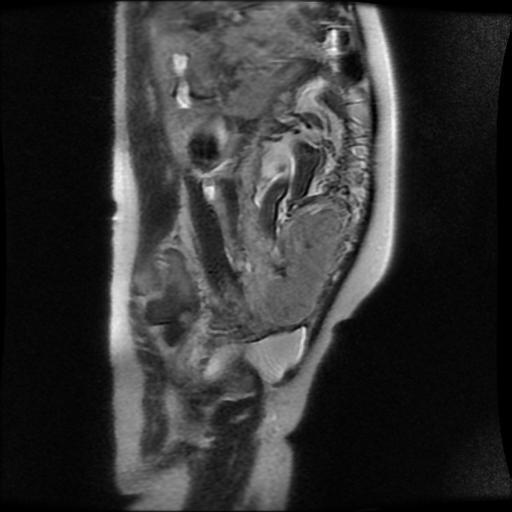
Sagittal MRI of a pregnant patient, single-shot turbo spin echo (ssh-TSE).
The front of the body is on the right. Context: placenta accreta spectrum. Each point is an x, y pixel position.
Paraspinal muscle: (147, 137).
Maternal bowel: (203, 149).
Iliopsoas muscle: (217, 267).
Placenta: (303, 286) and (256, 294).
Subcutaneous fat: (131, 418).
Hip or thigh muscle: (224, 469).